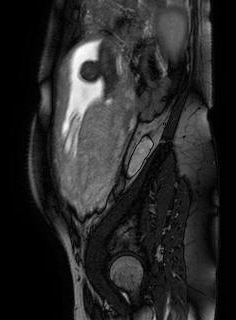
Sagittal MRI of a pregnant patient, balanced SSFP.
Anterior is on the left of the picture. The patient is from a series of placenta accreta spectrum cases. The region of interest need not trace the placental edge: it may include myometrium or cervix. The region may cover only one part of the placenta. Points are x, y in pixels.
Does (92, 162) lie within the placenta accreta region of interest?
Yes, it lies within the region.
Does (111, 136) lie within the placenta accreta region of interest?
Yes, it is inside.
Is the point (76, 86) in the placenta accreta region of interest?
No, it is outside.